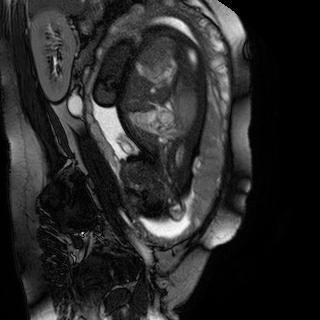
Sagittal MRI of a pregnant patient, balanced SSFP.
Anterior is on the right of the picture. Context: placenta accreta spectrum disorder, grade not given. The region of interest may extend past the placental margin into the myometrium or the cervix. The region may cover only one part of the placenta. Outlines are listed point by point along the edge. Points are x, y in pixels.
From top to bottom the region of interest for placenta accreta covers roughly 45% of the picture. It fills about 3% of the picture.
Position of the region of interest for placenta accreta: outline 208,101 191,220 177,238 169,239 157,238 142,224 149,237 160,244 173,245 186,240 199,227 213,202 221,165 222,125 215,106.